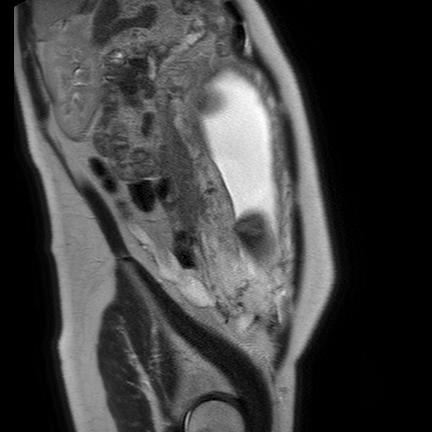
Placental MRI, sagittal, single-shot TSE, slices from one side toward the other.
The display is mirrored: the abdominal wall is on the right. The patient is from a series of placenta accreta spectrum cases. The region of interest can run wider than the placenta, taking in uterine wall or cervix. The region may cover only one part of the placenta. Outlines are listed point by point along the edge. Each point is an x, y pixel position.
Image 1: placenta accreta region of interest, outline 169,114 162,117 168,169 216,304 223,312 248,310 261,315 273,312 288,288 291,268 286,253 278,270 267,277 255,275 242,265 231,224 233,203 213,162 190,128 180,117.
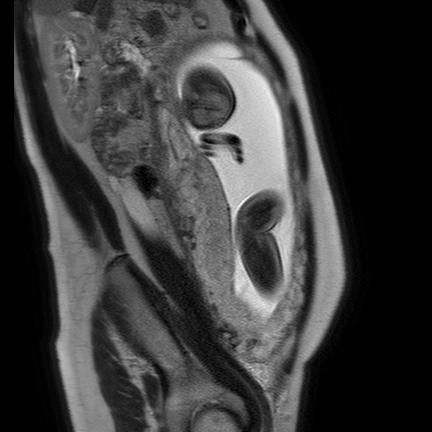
Image 2: region of interest, outline 179,141 164,145 159,151 208,310 226,346 238,359 251,362 267,359 293,322 292,300 280,308 270,325 263,325 232,295 231,239 225,197 208,160 193,144.
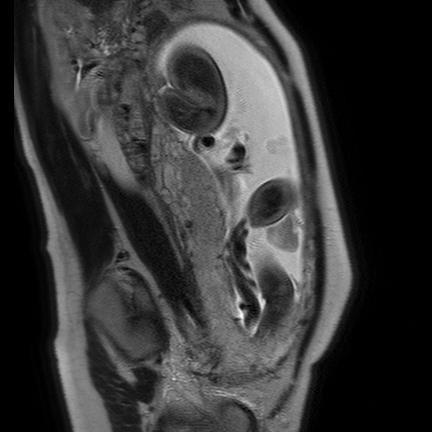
Image 3: region of interest, outline 174,141 152,148 154,177 202,300 207,353 222,382 255,378 273,367 297,336 299,306 271,339 243,336 233,318 222,262 224,215 215,180 193,153.
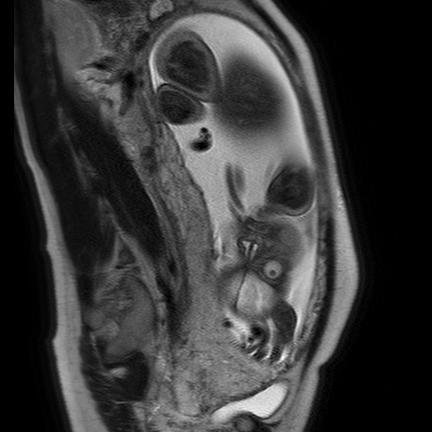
Image 4: region of interest, outline 162,124 154,129 155,178 180,245 186,302 184,328 167,364 170,390 182,411 206,413 253,393 270,381 275,369 250,360 225,332 209,266 201,193.
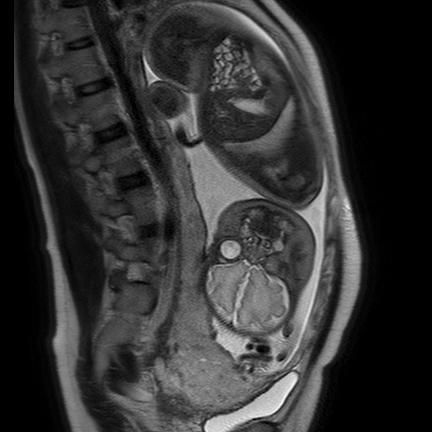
Image 5: region of interest, outline 158,121 154,124 172,173 179,208 179,271 177,303 165,329 155,372 169,420 177,424 196,423 244,403 271,383 272,376 244,373 214,339 211,317 197,283 204,225 191,195 179,149 166,125.
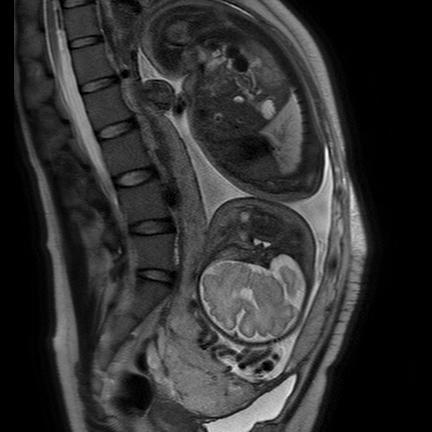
Image 6: region of interest, outline 154,112 147,115 149,124 178,194 181,250 176,289 147,348 155,392 150,417 211,419 234,412 264,393 303,359 319,337 339,279 340,227 336,223 330,235 320,288 287,366 272,383 247,385 238,381 200,347 196,337 195,327 198,327 189,313 187,294 205,241 205,215 185,148 173,125.
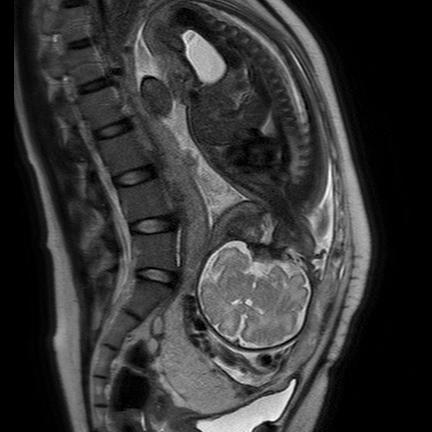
Image 7: region of interest, outline 138,104 161,151 166,176 184,211 179,281 153,329 154,380 146,399 148,413 149,417 158,422 207,417 242,405 290,381 319,339 340,286 340,268 333,247 326,279 308,321 290,358 275,378 267,386 260,388 238,386 208,361 187,337 182,304 204,249 206,221 202,204 177,143 164,126.
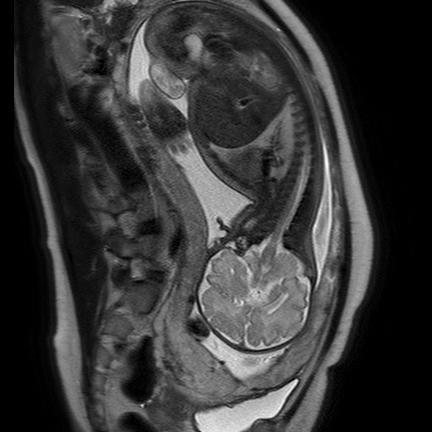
Image 8: region of interest, outline 152,136 142,143 179,213 181,238 179,263 155,316 162,372 146,409 148,416 181,421 211,406 247,399 297,375 320,342 330,314 332,286 326,273 313,320 274,368 246,380 229,373 186,327 188,307 208,242 206,219 173,159.
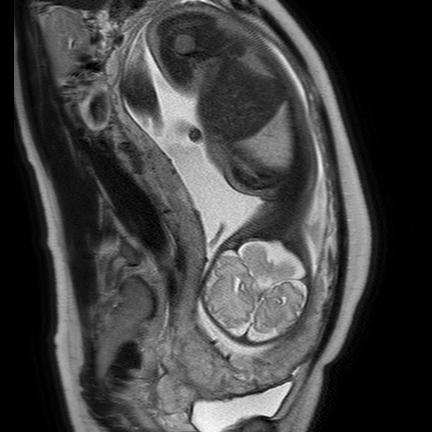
Image 9: region of interest, outline 120,124 124,136 140,152 147,185 182,251 182,293 175,329 166,337 161,352 165,400 175,407 184,406 206,398 257,391 285,378 293,366 308,358 316,341 325,307 328,257 321,266 316,295 300,330 249,367 232,367 208,343 195,323 195,294 204,261 204,236 188,195 163,153 147,137.
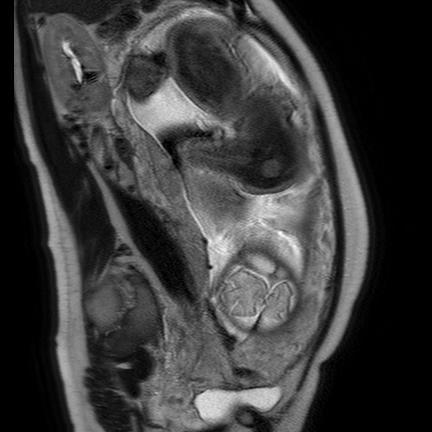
Image 10: region of interest, outline 144,132 133,150 136,181 176,235 196,294 196,309 186,330 187,354 182,374 193,382 214,386 271,385 304,353 319,330 324,300 311,271 305,305 287,327 272,336 248,339 238,345 224,343 206,306 202,240 183,202 176,169 167,153.
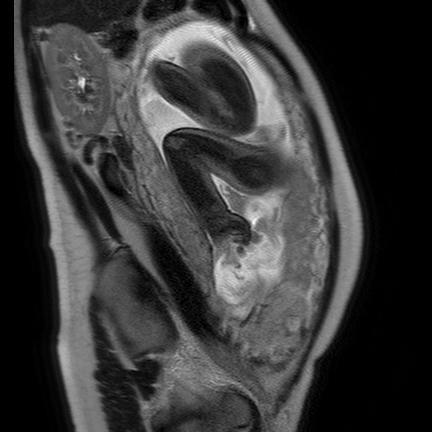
Image 11: region of interest, outline 148,138 146,170 140,186 144,202 162,221 188,270 207,289 215,331 258,363 278,367 302,345 324,298 331,272 324,197 306,159 292,180 292,194 287,198 284,277 262,318 242,323 226,314 217,300 203,233.
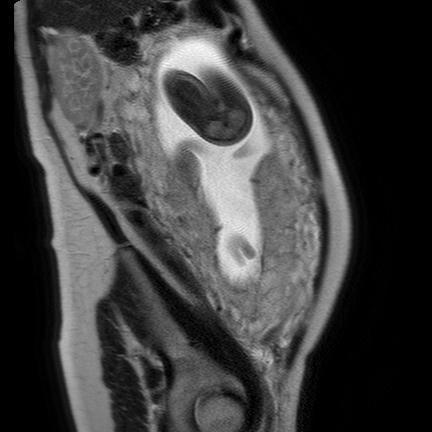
Image 12: region of interest, outline 277,152 264,160 256,176 264,273 242,289 222,281 214,266 209,213 168,163 153,156 141,177 151,212 203,283 216,313 233,337 250,342 280,342 294,333 315,288 322,220 310,190.
The region is largest on image 12.